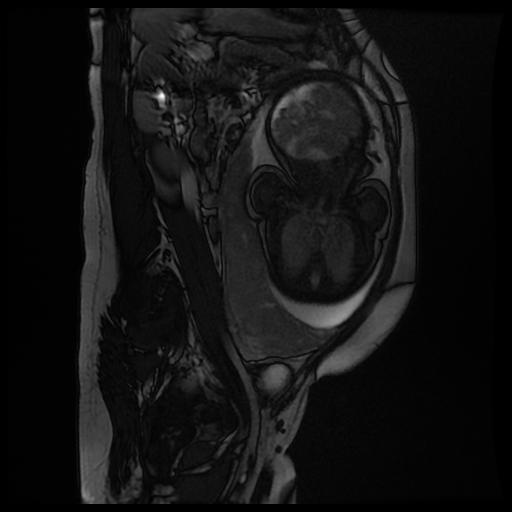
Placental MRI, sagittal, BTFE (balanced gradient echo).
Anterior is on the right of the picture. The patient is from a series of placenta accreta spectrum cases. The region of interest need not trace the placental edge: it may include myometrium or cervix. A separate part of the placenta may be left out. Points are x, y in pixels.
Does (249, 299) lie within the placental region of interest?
Yes, it is inside.
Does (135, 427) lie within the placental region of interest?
No, it lies outside the region.